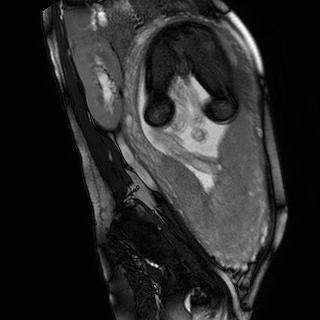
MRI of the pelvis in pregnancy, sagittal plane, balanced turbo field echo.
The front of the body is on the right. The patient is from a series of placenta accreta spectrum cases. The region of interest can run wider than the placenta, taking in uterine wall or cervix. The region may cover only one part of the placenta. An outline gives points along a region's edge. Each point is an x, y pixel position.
Placental region of interest: outline 245,105 220,142 221,173 208,196 187,171 164,154 156,159 156,178 161,187 193,233 225,266 248,264 261,253 267,239 261,135 256,114.
- From top to bottom the region covers roughly 50% of the picture.
- At its thickest the region measures about 45% of its long extent.